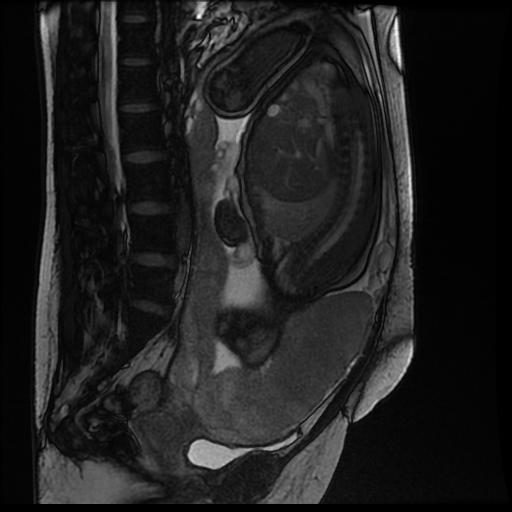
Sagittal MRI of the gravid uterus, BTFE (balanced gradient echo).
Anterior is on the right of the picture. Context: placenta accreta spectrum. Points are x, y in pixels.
Maternal vertebral body: (139, 84) and (162, 181).
Amniotic fluid: (245, 285).
Placenta: (319, 342).
Pubic bone: (248, 476).